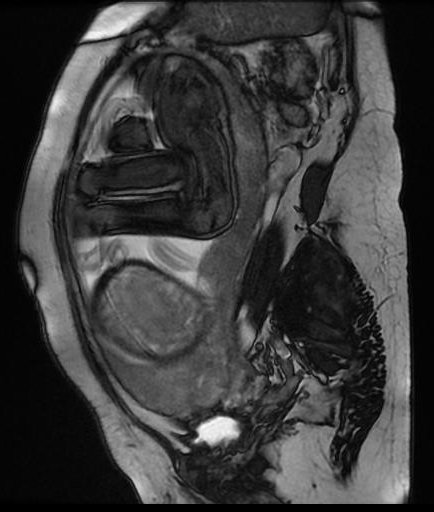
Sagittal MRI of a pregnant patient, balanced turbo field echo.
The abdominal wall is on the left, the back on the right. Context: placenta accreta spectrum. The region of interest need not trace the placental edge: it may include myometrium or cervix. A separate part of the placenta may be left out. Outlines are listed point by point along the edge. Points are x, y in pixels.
{"placenta accreta region of interest": "outline 209,56 239,84 254,110 264,139 267,182 257,238 232,320 238,358 227,396 209,414 175,417 147,410 136,401 111,372 95,342 131,365 164,365 186,361 202,349 216,325 218,298 202,265 232,229 243,203 232,104 209,64"}
From top to bottom the region covers roughly 70% of the picture.